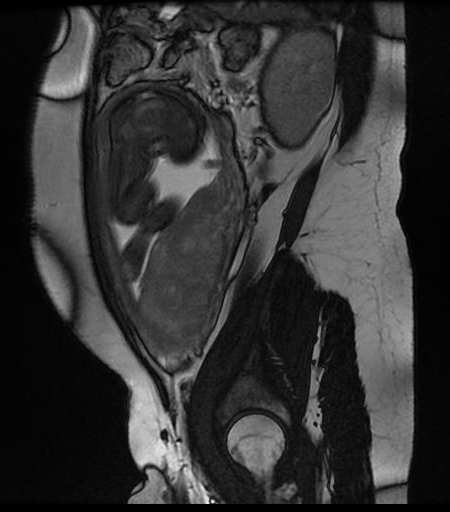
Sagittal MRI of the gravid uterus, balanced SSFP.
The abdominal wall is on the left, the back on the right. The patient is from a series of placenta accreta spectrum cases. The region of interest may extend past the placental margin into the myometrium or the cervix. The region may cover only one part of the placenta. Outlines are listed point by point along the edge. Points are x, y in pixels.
Position of the placenta accreta region of interest: outline (237, 163) (245, 191) (218, 310) (199, 353) (171, 373) (133, 324) (144, 273) (154, 244) (191, 198).
The region fills about 6% of the picture. From top to bottom the region covers roughly 40% of the picture.